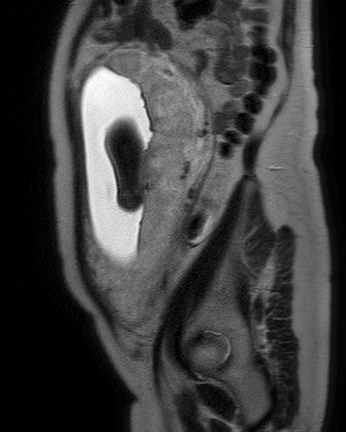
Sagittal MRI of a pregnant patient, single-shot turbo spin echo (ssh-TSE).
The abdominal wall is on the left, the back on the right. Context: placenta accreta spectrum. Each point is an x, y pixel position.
{"fetal limb": "(126, 152)", "amniotic fluid": "(116, 230)", "gluteal muscle": "(263, 240) and (282, 389)", "placenta": "(148, 285)", "iliopsoas muscle": "(171, 333)", "femoral head": "(206, 373)"}